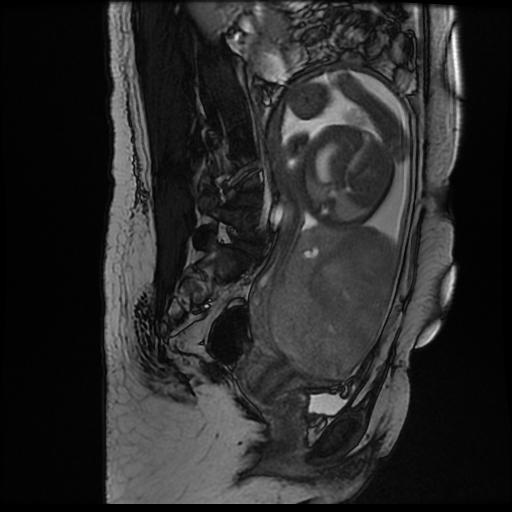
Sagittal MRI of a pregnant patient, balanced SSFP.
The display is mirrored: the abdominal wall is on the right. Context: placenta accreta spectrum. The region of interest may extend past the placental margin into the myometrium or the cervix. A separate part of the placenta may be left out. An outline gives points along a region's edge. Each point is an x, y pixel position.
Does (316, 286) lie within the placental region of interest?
Yes.
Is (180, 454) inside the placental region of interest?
No.
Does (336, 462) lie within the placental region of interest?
No, it lies outside the region.
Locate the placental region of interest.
Placental region of interest: outline (322, 228) (276, 236) (253, 282) (253, 342) (239, 368) (244, 391) (262, 403) (354, 373) (385, 326) (398, 282) (395, 244) (381, 231).